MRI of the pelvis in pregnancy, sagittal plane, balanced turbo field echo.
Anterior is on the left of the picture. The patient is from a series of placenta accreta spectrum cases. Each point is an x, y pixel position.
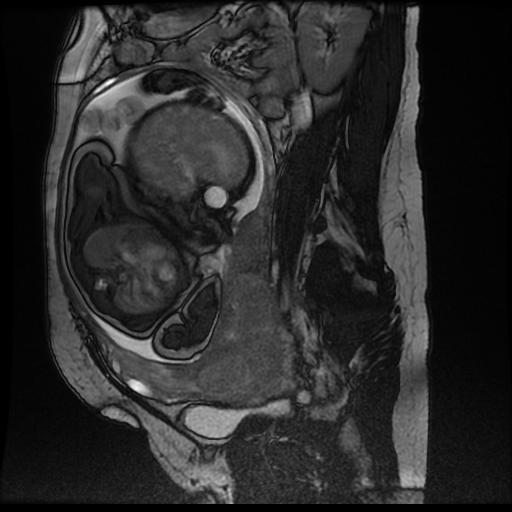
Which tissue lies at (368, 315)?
Gluteal muscle.
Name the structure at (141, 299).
Fetal trunk.
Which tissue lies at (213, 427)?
Maternal bladder.
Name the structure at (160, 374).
Placenta.
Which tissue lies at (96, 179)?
Fetal limb.